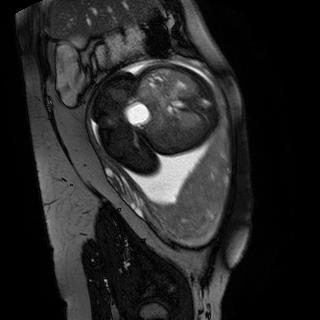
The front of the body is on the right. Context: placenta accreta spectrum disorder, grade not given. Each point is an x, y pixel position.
Sagittal MRI of the gravid uterus, balanced steady-state free precession.
Position of the maternal bowel: (158, 42).
Position of the fetal trunk: (163, 143).
Position of the placenta: (218, 145) and (194, 221).
Position of the subcutaneous fat: (68, 204) and (76, 281).
Position of the gluteal muscle: (112, 230).
Position of the iliopsoas muscle: (148, 271).